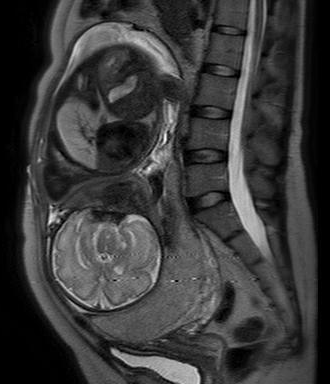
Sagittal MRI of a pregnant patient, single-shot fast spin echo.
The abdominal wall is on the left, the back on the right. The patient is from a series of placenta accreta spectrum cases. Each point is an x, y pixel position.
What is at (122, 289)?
Fetal brain.
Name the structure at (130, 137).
Fetal trunk.
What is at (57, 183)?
Fetal limb.
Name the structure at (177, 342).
Cervix.
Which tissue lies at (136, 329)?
Placenta.